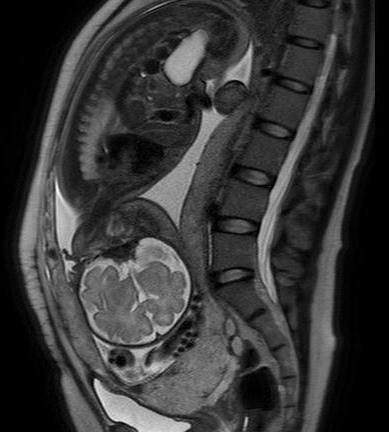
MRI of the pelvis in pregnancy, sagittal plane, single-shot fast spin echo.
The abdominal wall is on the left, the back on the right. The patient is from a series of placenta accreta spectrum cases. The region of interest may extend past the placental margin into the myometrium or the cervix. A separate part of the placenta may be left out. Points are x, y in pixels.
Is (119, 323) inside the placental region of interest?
No, it lies outside the region.
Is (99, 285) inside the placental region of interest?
No, it lies outside the region.